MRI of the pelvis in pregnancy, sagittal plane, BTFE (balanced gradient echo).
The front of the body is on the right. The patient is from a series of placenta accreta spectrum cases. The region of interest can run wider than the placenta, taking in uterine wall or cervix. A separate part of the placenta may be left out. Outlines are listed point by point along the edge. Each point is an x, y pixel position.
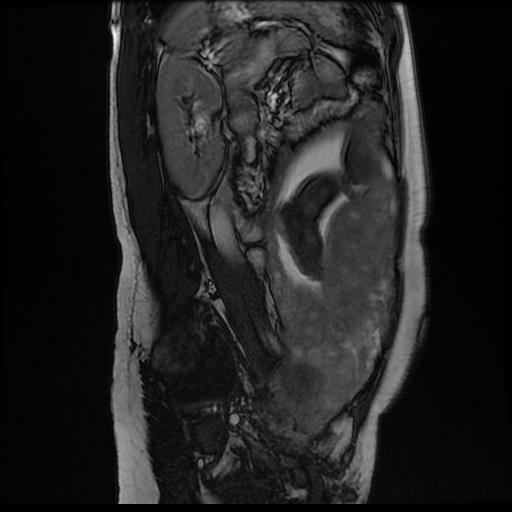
Region of interest for placenta accreta: outline 388,177 364,190 336,215 331,228 329,283 322,297 311,292 273,254 272,283 289,349 295,357 334,376 352,376 370,367 387,323 396,244 394,194.
- The region takes up about 6% of the picture's area.